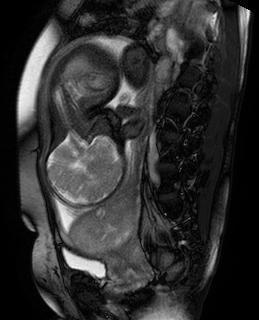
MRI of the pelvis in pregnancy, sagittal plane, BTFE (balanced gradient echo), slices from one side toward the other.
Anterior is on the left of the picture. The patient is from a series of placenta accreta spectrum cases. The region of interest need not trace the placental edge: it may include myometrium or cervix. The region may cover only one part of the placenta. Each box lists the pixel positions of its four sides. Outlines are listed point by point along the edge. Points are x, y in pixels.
Image 1: placental region of interest, outline (138, 143) (143, 149) (139, 236) (152, 274) (140, 288) (119, 291) (109, 286) (106, 263) (79, 252) (60, 238) (87, 212) (114, 199) (128, 178).
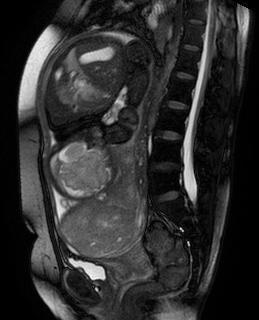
Image 2: region of interest, outline (146, 132) (149, 187) (143, 240) (154, 272) (146, 280) (120, 283) (107, 265) (69, 251) (56, 228) (74, 205) (103, 199) (119, 178) (114, 148) (128, 146).
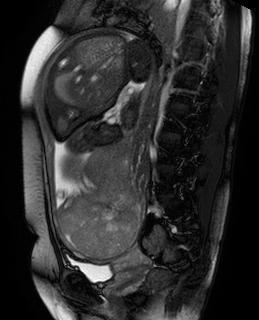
Image 3: region of interest, box left=53, top=128, right=151, bottom=263.
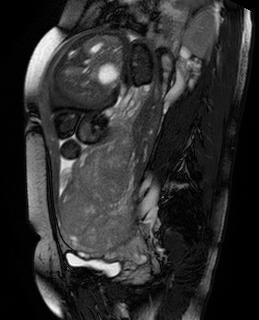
Image 4: region of interest, box left=55, top=120, right=155, bottom=259.
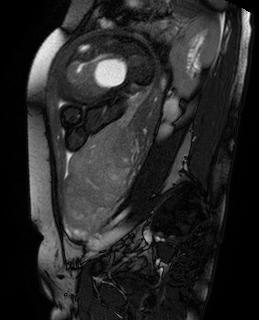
Image 5: region of interest, outline (147, 88) (162, 97) (156, 131) (123, 202) (96, 236) (83, 244) (67, 235) (57, 192) (70, 177) (71, 159) (78, 150) (89, 138) (122, 118) (133, 98).